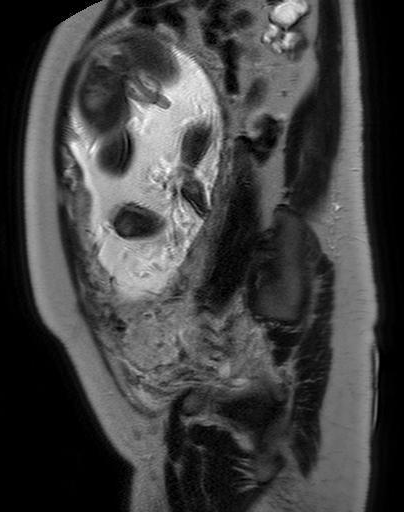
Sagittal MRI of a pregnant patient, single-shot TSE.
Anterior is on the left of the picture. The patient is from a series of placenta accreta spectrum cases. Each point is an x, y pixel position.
Fetal limb: (124, 66).
Amniotic fluid: (191, 97) and (157, 151).
Iliopsoas muscle: (248, 257).
Hip bone: (295, 274).
Myometrium: (108, 316).
Gluteal muscle: (313, 355).
Placenta: (152, 357).
Femoral head: (260, 414).
Hip or thigh muscle: (183, 443).